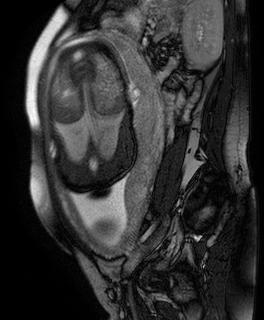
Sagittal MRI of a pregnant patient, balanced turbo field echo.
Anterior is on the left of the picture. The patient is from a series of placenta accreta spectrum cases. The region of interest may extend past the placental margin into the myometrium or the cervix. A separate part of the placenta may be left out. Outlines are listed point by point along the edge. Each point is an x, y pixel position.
At its thickest the placental region of interest measures about 15% of its long extent.
{"placental region of interest": "outline 110,29 131,37 142,47 161,91 163,103 165,133 160,164 132,246 126,246 124,241 129,224 125,184 139,160 139,140 135,124 136,108 141,94 121,51 105,32"}